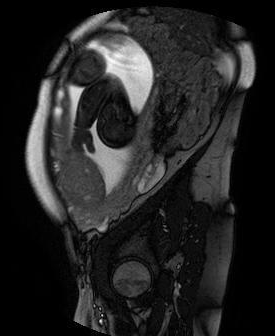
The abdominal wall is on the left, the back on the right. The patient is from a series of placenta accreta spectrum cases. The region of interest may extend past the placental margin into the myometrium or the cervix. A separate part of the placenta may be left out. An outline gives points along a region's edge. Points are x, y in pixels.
Sagittal MRI of the gravid uterus.
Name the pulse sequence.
Balanced turbo field echo.
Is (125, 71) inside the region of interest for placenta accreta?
No, it is outside.
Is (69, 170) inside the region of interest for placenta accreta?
Yes, it is inside.
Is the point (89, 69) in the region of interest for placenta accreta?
No.
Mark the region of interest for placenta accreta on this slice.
Region of interest for placenta accreta: outline 63,151 82,154 94,163 101,177 101,206 88,217 75,218 53,188 50,160.